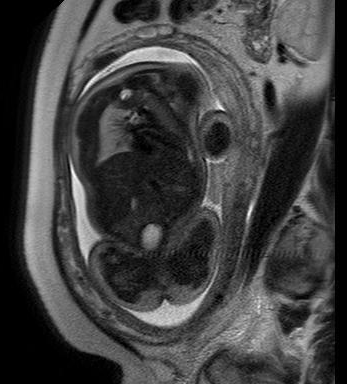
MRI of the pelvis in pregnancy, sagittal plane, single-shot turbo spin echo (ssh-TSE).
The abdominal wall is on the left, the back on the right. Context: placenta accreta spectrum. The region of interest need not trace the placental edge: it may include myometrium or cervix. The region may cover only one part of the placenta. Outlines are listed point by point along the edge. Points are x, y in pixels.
Placenta accreta region of interest: outline 173,35 191,35 230,61 245,78 249,101 259,122 252,186 234,268 220,302 196,319 196,312 211,289 225,249 224,197 229,162 239,147 243,129 231,115 203,66 185,53 154,43.
- At its thickest the region measures about 10% of its long extent.